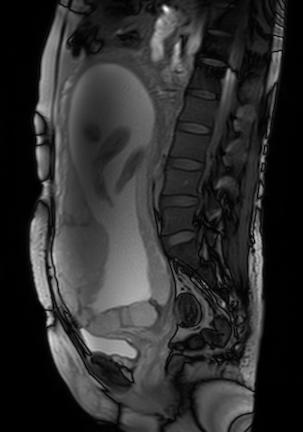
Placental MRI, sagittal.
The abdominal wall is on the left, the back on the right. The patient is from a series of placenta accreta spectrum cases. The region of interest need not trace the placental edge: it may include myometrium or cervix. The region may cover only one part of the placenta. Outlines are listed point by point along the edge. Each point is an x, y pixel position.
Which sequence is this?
BTFE (balanced gradient echo).
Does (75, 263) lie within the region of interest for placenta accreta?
Yes.
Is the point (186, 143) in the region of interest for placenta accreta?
No, it lies outside the region.
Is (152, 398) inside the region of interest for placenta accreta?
No.
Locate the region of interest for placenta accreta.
Region of interest for placenta accreta: outline (71, 166) (77, 185) (104, 233) (103, 258) (78, 299) (92, 311) (120, 304) (146, 305) (154, 299) (152, 257) (139, 210) (144, 172) (150, 184) (158, 249) (174, 275) (171, 308) (178, 326) (150, 345) (95, 332) (77, 318) (70, 306) (68, 310) (60, 296) (52, 258) (53, 216) (56, 198) (62, 184) (65, 192) (64, 179).